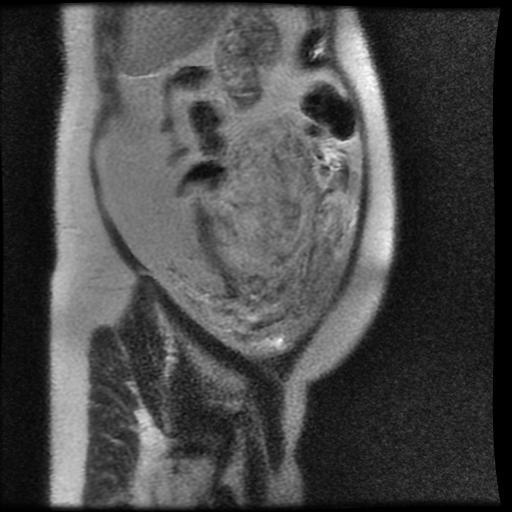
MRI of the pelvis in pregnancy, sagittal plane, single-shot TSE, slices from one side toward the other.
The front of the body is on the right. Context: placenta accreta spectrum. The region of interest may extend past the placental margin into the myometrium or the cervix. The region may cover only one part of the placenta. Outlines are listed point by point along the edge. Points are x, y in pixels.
Image 1: placenta accreta region of interest, outline (252, 130) (245, 130) (233, 167) (201, 209) (215, 273) (236, 317) (266, 333) (306, 296) (321, 193) (304, 153) (279, 135).
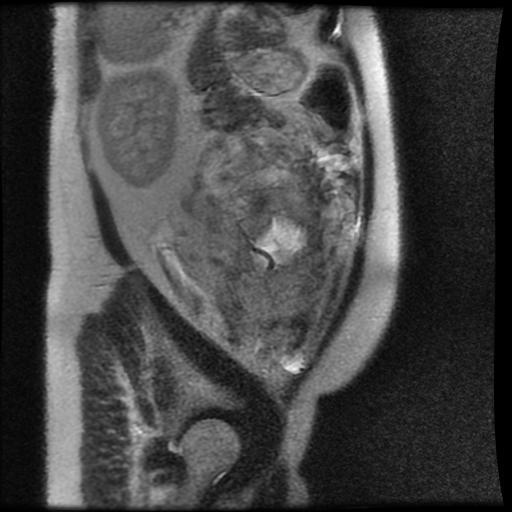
Image 2: region of interest, outline (279, 182) (190, 205) (176, 247) (199, 284) (218, 295) (238, 335) (275, 356) (304, 331) (314, 293) (311, 260) (300, 249) (276, 269) (251, 272) (250, 242) (274, 210) (305, 227) (314, 223) (309, 196).
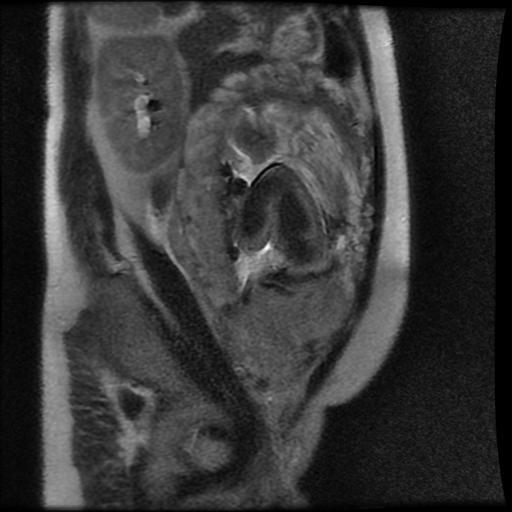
Image 3: region of interest, outline (217, 107) (194, 116) (183, 154) (182, 211) (204, 296) (248, 383) (265, 391) (292, 382) (320, 354) (347, 314) (347, 302) (338, 271) (331, 270) (302, 279) (260, 278) (233, 302).
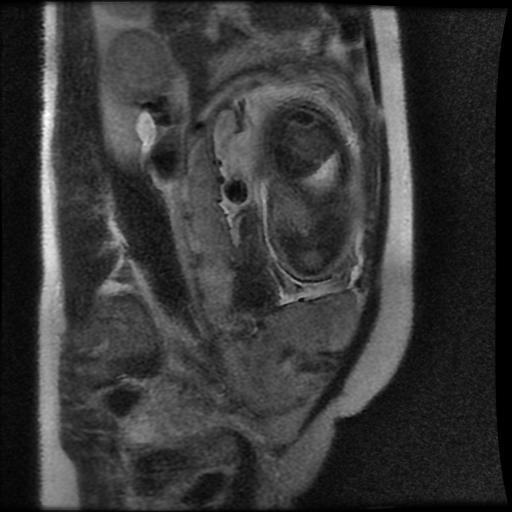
Image 4: region of interest, outline (206, 131) (194, 140) (183, 162) (179, 197) (203, 314) (203, 338) (229, 393) (244, 411) (275, 415) (305, 398) (330, 373) (359, 307) (354, 291) (348, 291) (287, 304) (256, 322) (238, 318) (230, 302) (230, 233) (219, 207) (217, 172).
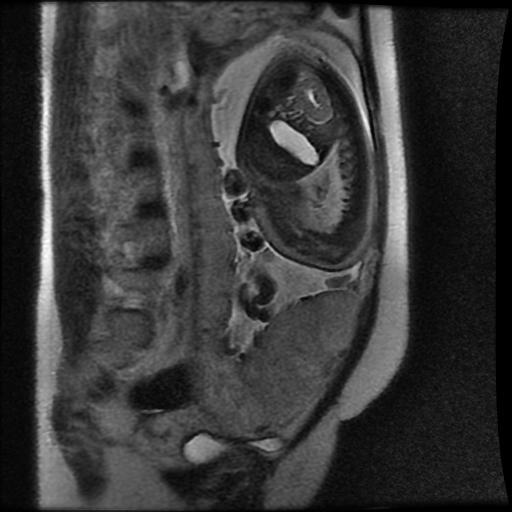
Image 5: region of interest, outline (206, 102) (192, 103) (182, 122) (193, 206) (197, 351) (206, 431) (213, 438) (226, 440) (268, 438) (317, 398) (352, 340) (361, 301) (350, 292) (298, 301) (273, 320) (240, 360) (228, 353) (221, 336) (235, 246) (218, 191) (217, 151).
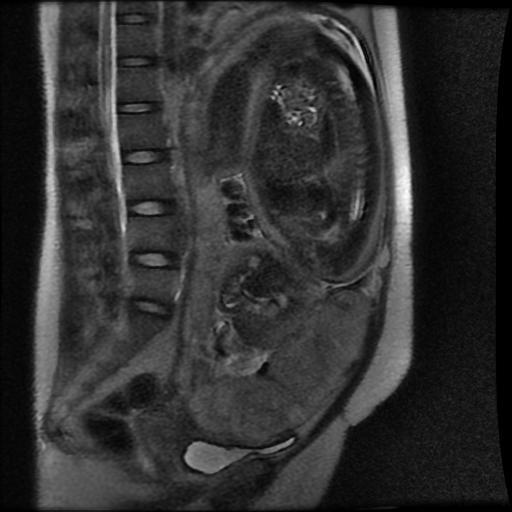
Image 6: region of interest, outline (197, 79) (183, 105) (193, 221) (176, 363) (163, 400) (139, 425) (149, 451) (156, 452) (175, 452) (196, 437) (255, 447) (283, 440) (338, 386) (368, 327) (368, 302) (338, 289) (255, 371) (218, 381) (207, 368) (206, 330) (231, 243) (222, 231) (208, 160) (205, 89).
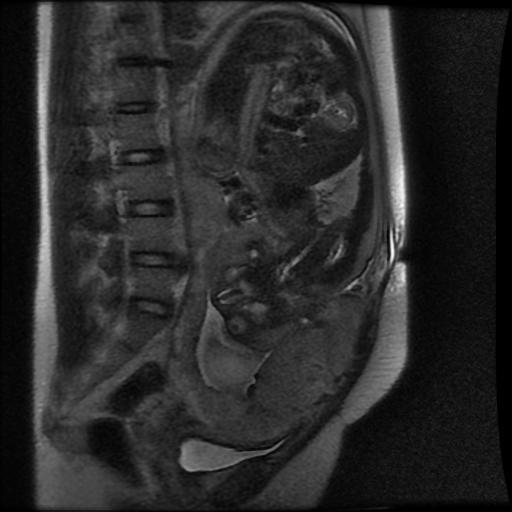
Image 7: region of interest, outline (184, 115) (170, 131) (188, 241) (187, 287) (172, 326) (167, 390) (140, 409) (133, 426) (146, 444) (196, 436) (258, 449) (305, 429) (344, 386) (364, 332) (364, 312) (337, 296) (325, 303) (268, 358) (247, 399) (232, 399) (206, 383) (197, 364) (198, 335) (224, 199) (189, 160).
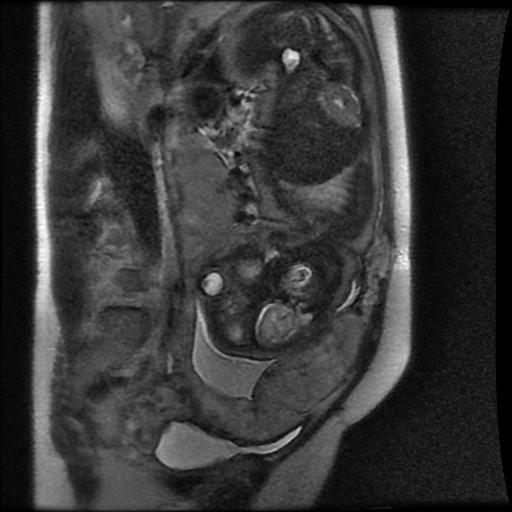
Image 8: region of interest, outline (184, 123) (169, 131) (163, 170) (181, 269) (173, 326) (174, 373) (193, 419) (236, 443) (273, 441) (302, 423) (345, 380) (363, 344) (366, 320) (357, 314) (335, 314) (332, 331) (278, 360) (257, 380) (253, 395) (246, 400) (219, 394) (204, 383) (192, 366) (193, 295) (205, 265) (235, 235) (238, 203) (220, 155).
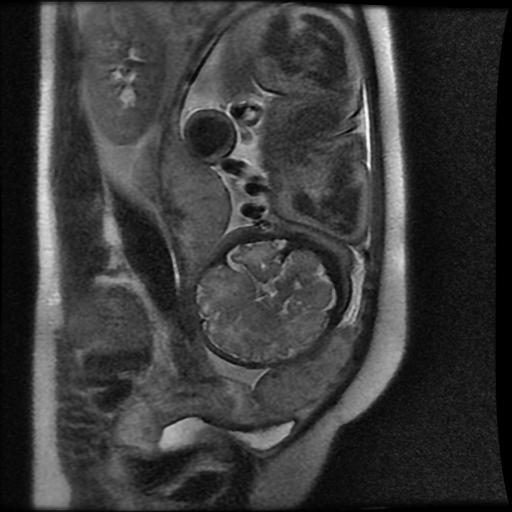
Image 9: region of interest, outline (175, 133) (165, 142) (161, 185) (183, 276) (185, 338) (205, 412) (208, 418) (258, 429) (296, 418) (332, 385) (344, 367) (353, 329) (329, 336) (308, 360) (273, 367) (250, 390) (217, 368) (199, 335) (195, 282) (225, 227) (229, 196) (222, 183) (183, 149).
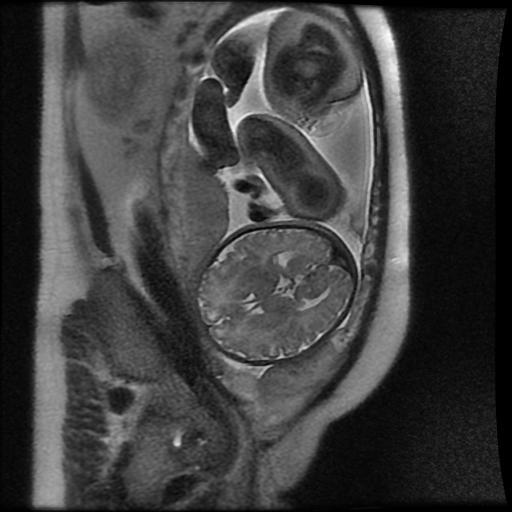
Image 10: region of interest, outline (182, 135) (162, 140) (160, 177) (165, 230) (200, 343) (212, 372) (250, 411) (287, 405) (310, 393) (332, 370) (338, 350) (329, 340) (314, 353) (256, 379) (232, 367) (217, 352) (198, 306) (195, 281) (225, 229) (225, 196).